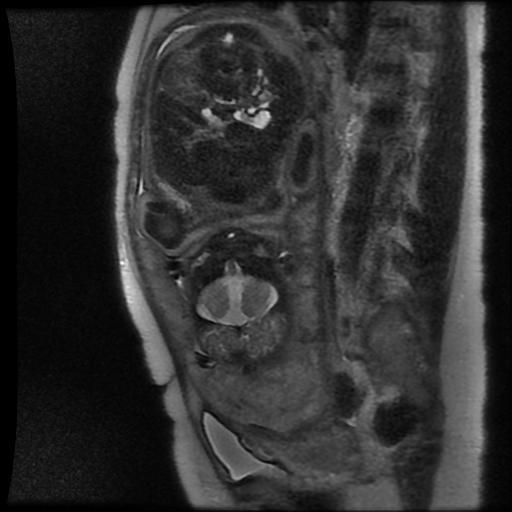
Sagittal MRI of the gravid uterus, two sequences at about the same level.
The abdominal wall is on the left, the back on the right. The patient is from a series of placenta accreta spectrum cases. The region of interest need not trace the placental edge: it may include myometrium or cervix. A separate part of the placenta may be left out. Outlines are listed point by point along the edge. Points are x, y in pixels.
Image 1, single-shot turbo spin echo: region of interest for placenta accreta, outline (322, 188) (318, 323) (328, 356) (332, 396) (304, 440) (275, 443) (231, 428) (200, 399) (151, 287) (141, 241) (151, 244) (163, 261) (202, 360) (217, 369) (275, 362) (285, 346) (299, 278) (290, 213).
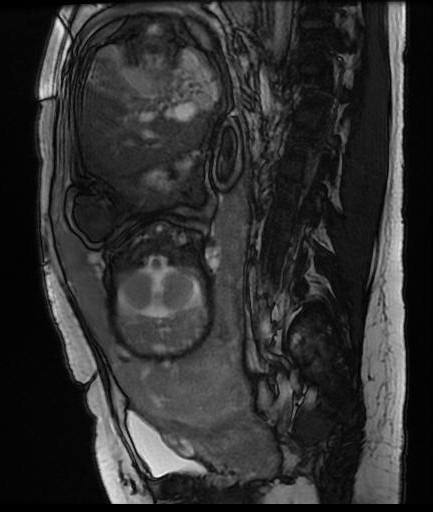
Image 2, BTFE (balanced gradient echo): region of interest, outline (63, 164) (65, 223) (94, 269) (111, 336) (125, 359) (161, 363) (187, 359) (207, 339) (221, 202) (246, 180) (238, 337) (242, 372) (270, 431) (266, 465) (221, 468) (186, 454) (128, 403) (71, 296) (52, 234) (54, 181).